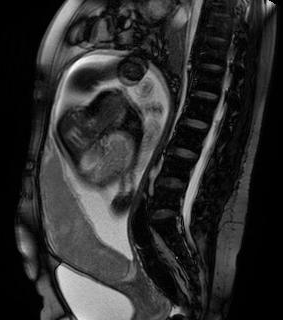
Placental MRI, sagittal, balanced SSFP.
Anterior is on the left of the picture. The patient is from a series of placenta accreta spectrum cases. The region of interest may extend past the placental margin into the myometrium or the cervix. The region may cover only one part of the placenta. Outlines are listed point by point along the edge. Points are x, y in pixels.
Position of the region of interest for placenta accreta: outline (49, 137) (63, 181) (99, 244) (133, 264) (137, 260) (168, 299) (170, 310) (166, 315) (151, 317) (125, 293) (65, 263) (49, 248) (36, 188) (42, 146).
The region takes up about 8% of the picture's area.